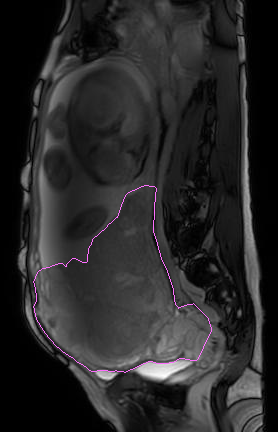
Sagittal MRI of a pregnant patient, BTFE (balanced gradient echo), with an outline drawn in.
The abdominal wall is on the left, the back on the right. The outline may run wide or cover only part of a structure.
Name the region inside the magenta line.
The placenta accreta region of interest. It fills about 15% of the picture. From top to bottom the region covers roughly 40% of the picture.